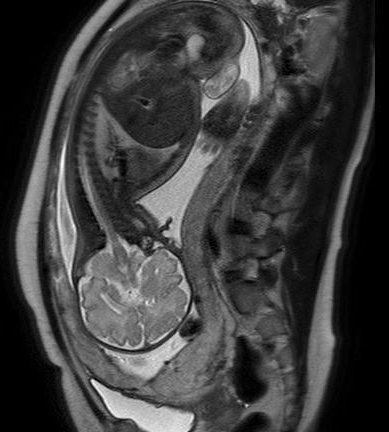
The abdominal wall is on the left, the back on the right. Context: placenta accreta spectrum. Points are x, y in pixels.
MRI of the pelvis in pregnancy, sagittal plane, single-shot fast spin echo.
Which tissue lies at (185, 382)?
Cervix.
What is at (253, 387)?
Rectum or sigmoid colon.
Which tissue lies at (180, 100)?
Fetal trunk.
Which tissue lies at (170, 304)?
Fetal brain.
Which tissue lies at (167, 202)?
Amniotic fluid.